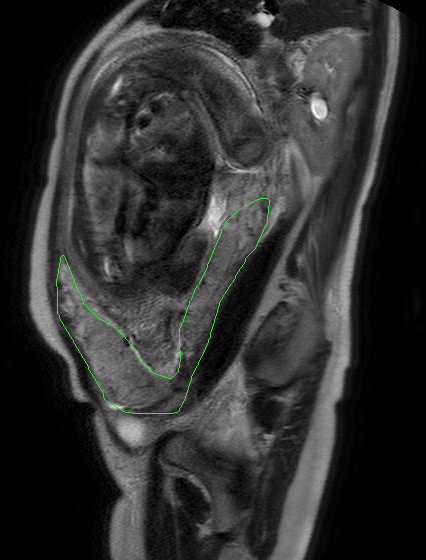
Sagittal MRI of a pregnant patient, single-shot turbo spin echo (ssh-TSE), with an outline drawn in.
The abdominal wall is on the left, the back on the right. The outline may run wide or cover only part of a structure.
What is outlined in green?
The placental region of interest. From top to bottom the region covers roughly 40% of the picture. It fills about 5% of the picture.